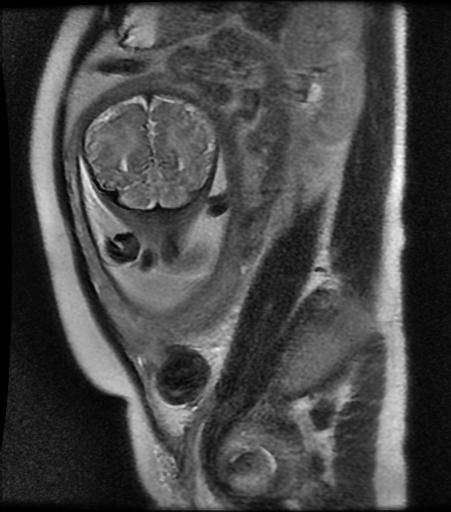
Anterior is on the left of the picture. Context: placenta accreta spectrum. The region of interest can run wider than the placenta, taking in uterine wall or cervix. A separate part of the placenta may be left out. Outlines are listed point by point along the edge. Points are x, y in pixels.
Sagittal MRI of the gravid uterus, single-shot turbo spin echo (ssh-TSE), slices from one side toward the other.
Image 1: region of interest for placenta accreta, outline 70,152 77,163 84,221 104,272 137,311 152,317 179,313 203,295 223,258 231,216 237,208 239,260 234,288 219,314 200,327 178,334 151,350 127,343 102,311 81,256 65,198 65,170.
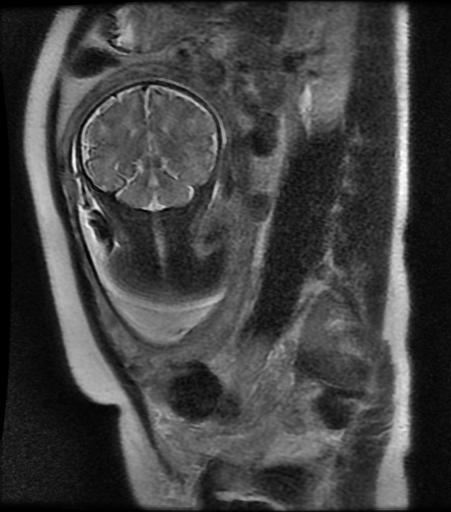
Image 2: region of interest, outline 66,180 74,185 78,223 101,289 120,320 138,341 159,347 184,341 219,307 243,268 244,270 244,287 238,309 225,338 210,355 186,359 177,367 167,381 162,399 145,389 123,361 102,321 84,277 63,208 62,183.
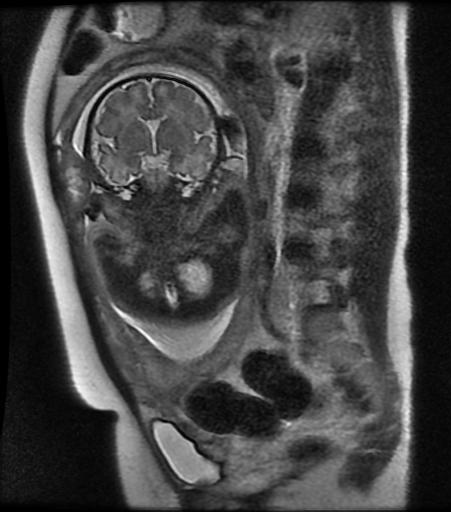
Image 3: region of interest, outline 59,144 64,144 78,156 86,173 88,190 82,206 83,246 92,279 108,306 169,360 189,363 208,356 222,339 251,281 251,308 232,362 167,403 146,402 126,381 103,346 61,195 52,147.
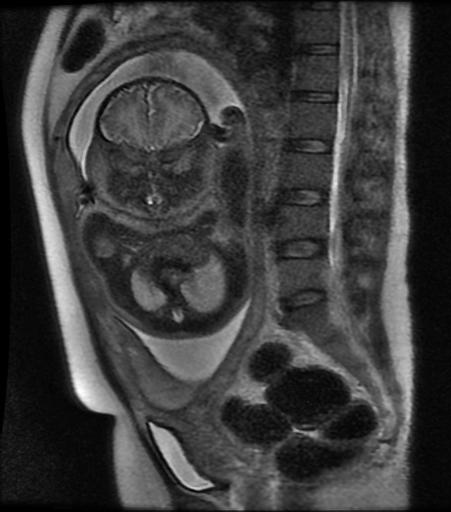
Image 4: region of interest, outline 63,140 75,162 70,222 88,277 103,306 132,331 161,372 182,384 203,384 210,402 210,420 198,430 170,428 145,413 129,398 108,359 73,264 59,205 52,169 56,146.
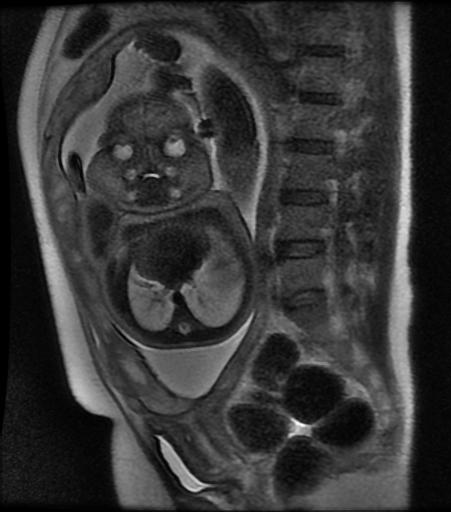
Image 5: region of interest, outline 105,45 112,54 112,75 102,95 70,119 60,141 60,166 73,204 75,245 96,281 116,334 136,349 165,391 181,397 228,392 221,426 236,453 234,471 222,478 199,478 176,447 137,416 114,384 46,193 43,149 54,111 75,74.
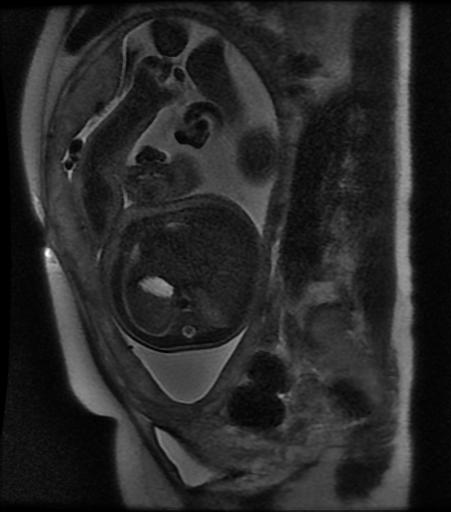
Image 6: region of interest, outline 117,28 123,49 118,81 109,100 82,123 64,146 60,156 64,182 89,249 98,297 108,323 142,368 165,394 184,403 198,402 224,384 215,415 231,427 223,451 209,454 181,442 148,416 116,382 99,344 84,291 55,235 50,217 47,145 54,110 66,82 87,52.
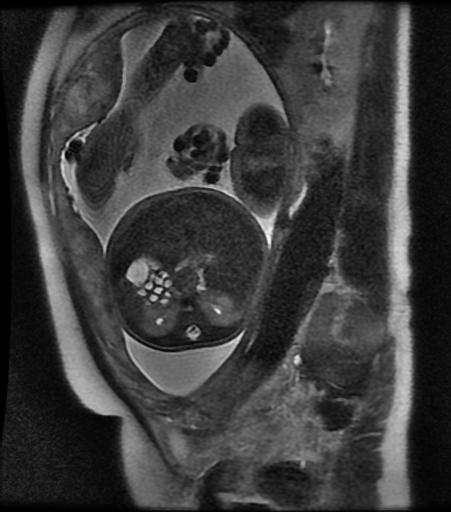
Image 7: region of interest, outline 116,28 120,55 117,89 103,112 77,128 60,148 60,178 74,208 95,235 114,318 127,351 147,382 190,401 180,411 167,413 142,405 122,387 101,351 75,285 46,183 53,102 86,47.
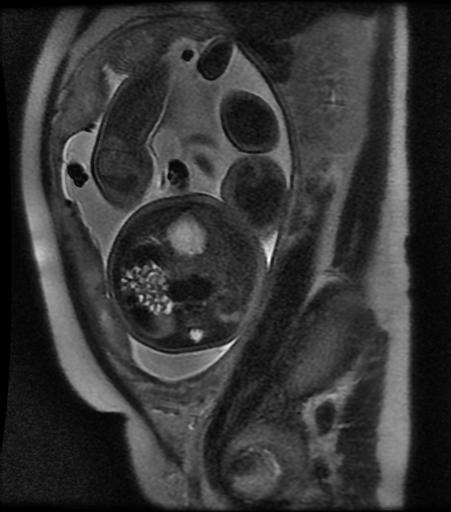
Image 8: region of interest, outline 157,17 197,17 216,23 222,31 196,40 180,36 152,60 126,69 108,59 103,65 100,110 59,146 55,177 89,241 104,297 119,320 129,356 125,362 106,344 76,292 44,161 51,108 84,57 128,21.
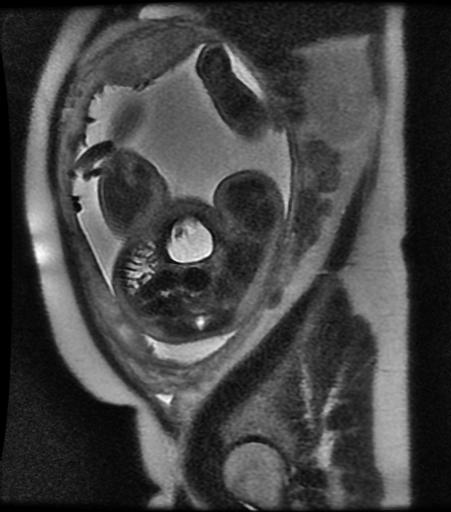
Image 9: region of interest, outline 155,23 192,23 208,27 218,34 219,40 202,42 184,50 140,82 103,83 89,97 67,151 68,188 76,231 111,300 151,355 151,362 129,355 105,335 81,293 57,210 54,140 65,93 81,66 116,41.
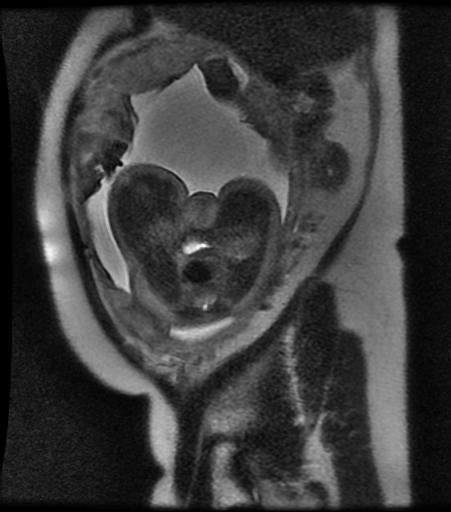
Image 10: region of interest, outline 158,36 193,38 217,54 195,60 175,78 149,89 119,90 130,120 125,149 113,149 101,159 83,207 88,234 109,281 121,297 168,328 168,340 153,343 111,321 89,278 76,224 68,135 73,105 85,81 107,59.
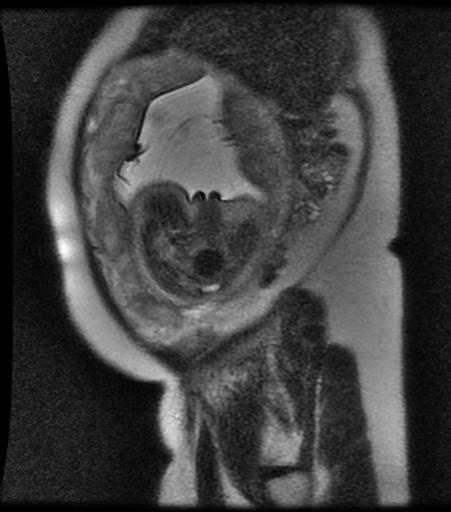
Image 11: region of interest, outline 160,53 202,57 256,96 280,128 292,193 287,233 279,241 265,195 240,166 243,151 227,125 225,91 212,71 149,100 109,186 135,275 187,320 166,348 120,316 85,224 77,156 82,116 107,72 139,55.
The region is largest on image 11.